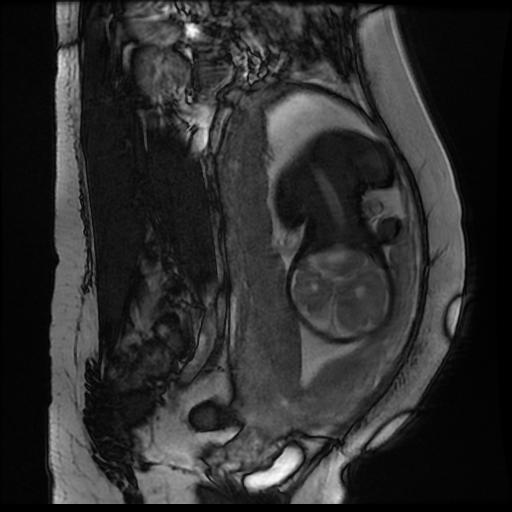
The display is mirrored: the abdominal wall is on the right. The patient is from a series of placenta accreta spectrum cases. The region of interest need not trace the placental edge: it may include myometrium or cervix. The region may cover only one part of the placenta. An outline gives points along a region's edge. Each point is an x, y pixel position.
MRI of the pelvis in pregnancy, sagittal plane.
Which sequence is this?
Balanced turbo field echo.
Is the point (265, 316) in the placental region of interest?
Yes.
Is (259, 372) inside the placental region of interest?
Yes.
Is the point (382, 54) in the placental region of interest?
No, it lies outside the region.
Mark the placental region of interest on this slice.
Placental region of interest: outline 250,99 231,118 217,157 233,327 233,397 238,407 233,438 225,445 222,460 223,467 236,472 274,461 295,434 336,436 366,411 406,357 420,321 427,271 424,224 406,181 408,215 393,246 396,288 390,316 380,333 350,355 326,363 304,389 298,380 299,320 285,298 278,260 268,240 264,133.